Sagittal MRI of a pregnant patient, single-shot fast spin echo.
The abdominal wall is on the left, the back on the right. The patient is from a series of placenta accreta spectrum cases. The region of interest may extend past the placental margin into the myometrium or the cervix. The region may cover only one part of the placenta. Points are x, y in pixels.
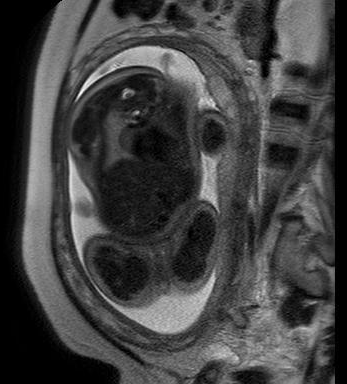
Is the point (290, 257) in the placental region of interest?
No, it is outside.
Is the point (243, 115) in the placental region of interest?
Yes.
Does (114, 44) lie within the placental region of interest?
No.